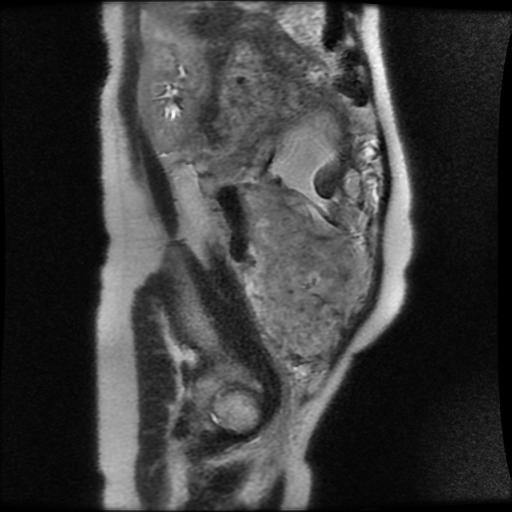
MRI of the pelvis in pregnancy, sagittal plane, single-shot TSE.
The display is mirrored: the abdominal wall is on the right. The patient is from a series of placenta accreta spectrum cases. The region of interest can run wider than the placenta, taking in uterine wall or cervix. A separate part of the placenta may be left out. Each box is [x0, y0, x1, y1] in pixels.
The placenta accreta region of interest is at most about 60% as thick as it is long.
Placenta accreta region of interest: box [242, 185, 373, 362].